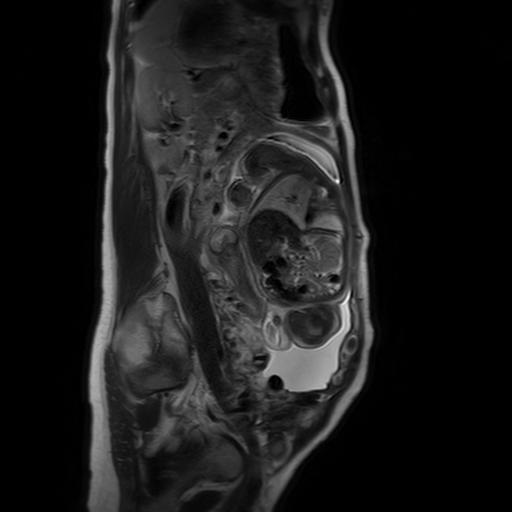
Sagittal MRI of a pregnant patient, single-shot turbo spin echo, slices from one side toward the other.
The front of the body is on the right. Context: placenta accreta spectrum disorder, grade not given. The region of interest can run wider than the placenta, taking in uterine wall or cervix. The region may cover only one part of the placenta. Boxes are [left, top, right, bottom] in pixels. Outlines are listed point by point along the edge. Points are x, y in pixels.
Image 1: placental region of interest, outline 210,282 232,367 232,386 258,422 275,465 288,456 300,433 317,417 331,386 304,394 289,393 265,375 265,349 256,323 239,302.
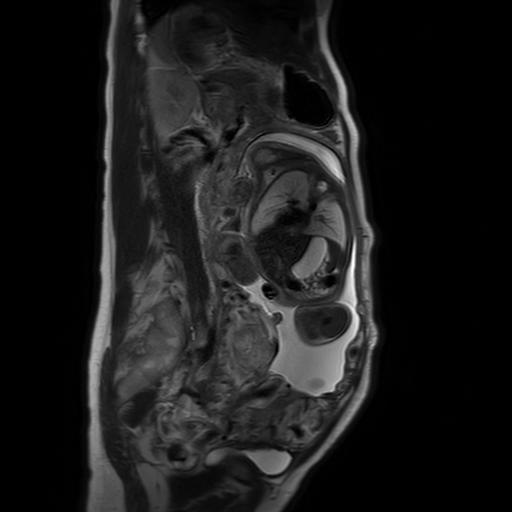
Image 2: region of interest, outline 224,284 213,354 171,404 174,428 185,446 200,452 226,445 302,446 333,419 353,380 311,399 265,370 279,341 276,326 246,293.
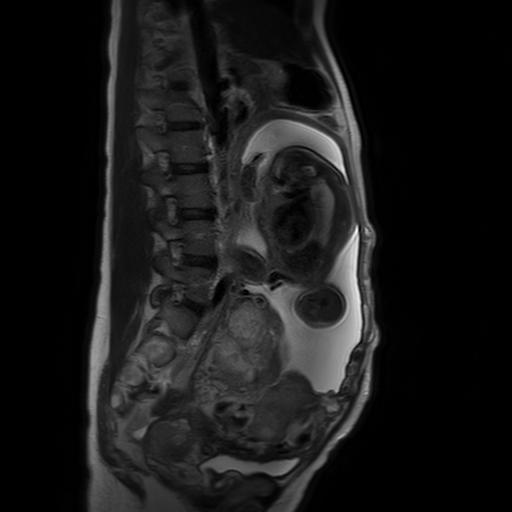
Image 3: region of interest, outline 251,294 227,294 198,361 191,401 147,429 143,447 154,469 191,475 226,452 244,460 299,457 343,412 350,394 316,392 298,370 280,369 284,321.
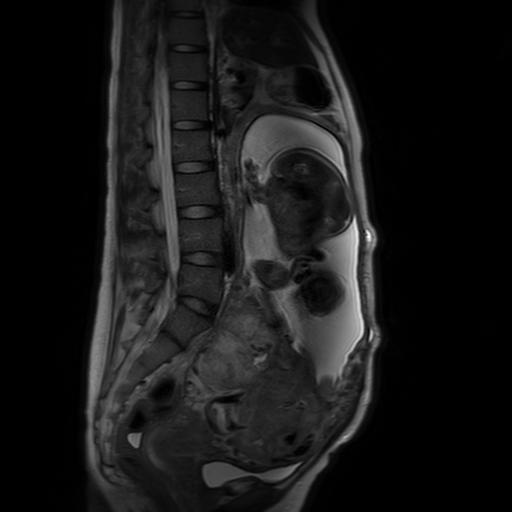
Image 4: region of interest, outline 240,282 185,370 179,410 141,438 153,458 169,466 218,462 260,472 297,462 352,403 366,340 352,349 337,387 324,378 314,386 270,295.
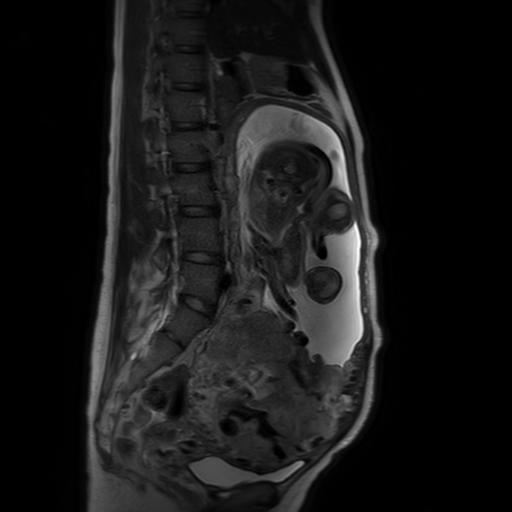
Image 5: region of interest, outline 238,288 206,335 190,408 179,420 150,428 152,459 167,467 210,454 259,474 330,442 359,410 364,378 357,355 342,367 313,365 288,327.
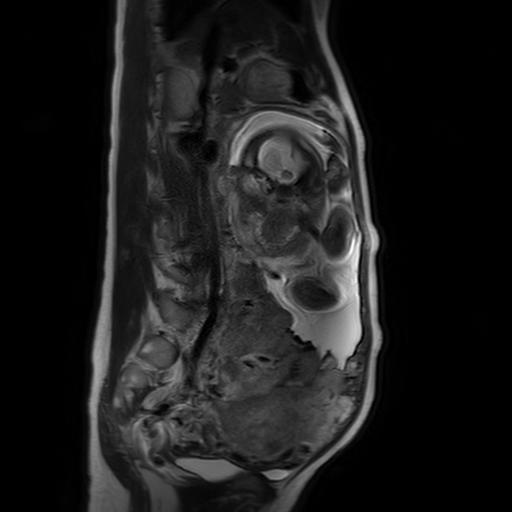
Image 6: region of interest, outline 228,255 211,337 173,416 180,444 194,456 227,458 243,468 294,468 346,430 361,356 358,348 346,370 331,354 321,363 288,334 292,314 267,290 256,265.
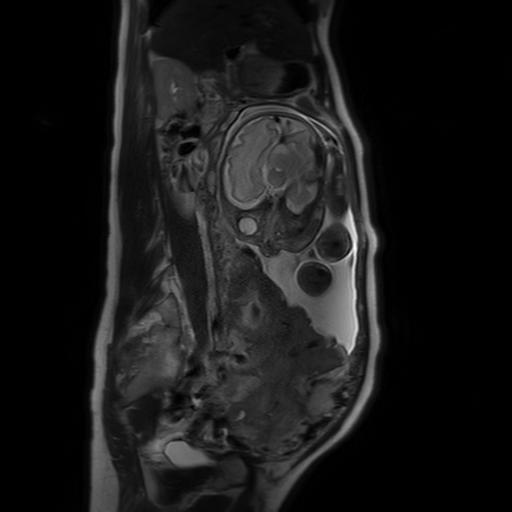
Image 7: region of interest, outline 220,226 211,226 219,339 190,358 190,374 168,410 183,436 214,457 248,453 271,459 304,452 343,412 364,369 364,353 347,355 335,339 312,330 306,315 263,279 249,248.
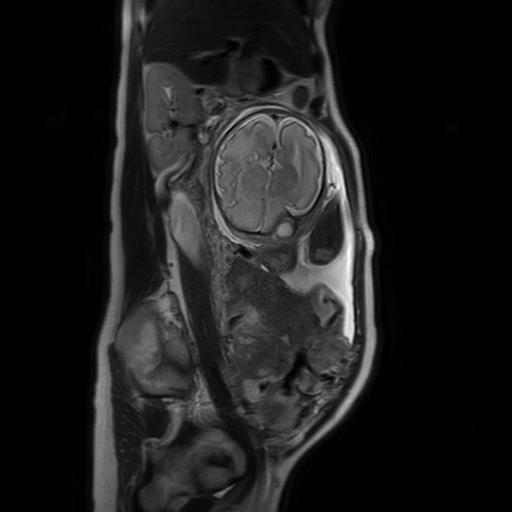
Image 8: region of interest, box [210, 230, 358, 444].
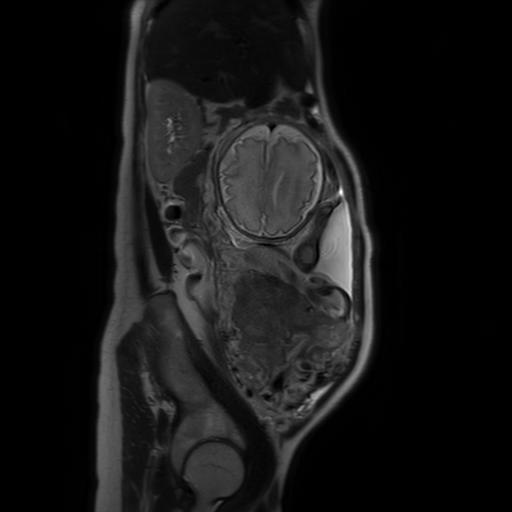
Image 9: region of interest, box [217, 244, 357, 418].
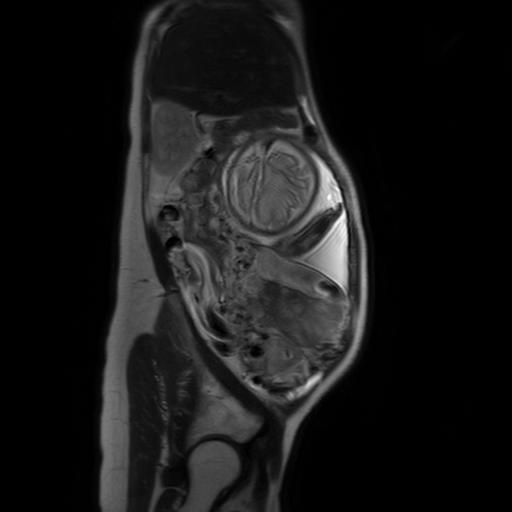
Image 10: region of interest, box [213, 218, 352, 395].
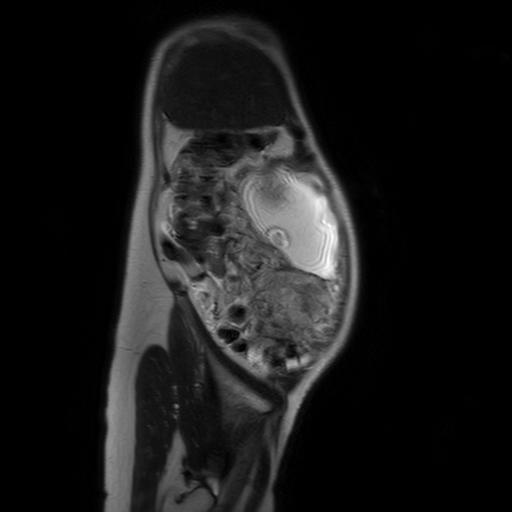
Image 11: region of interest, outline 227,190 224,224 255,336 291,341 301,352 328,349 341,310 338,286 286,263.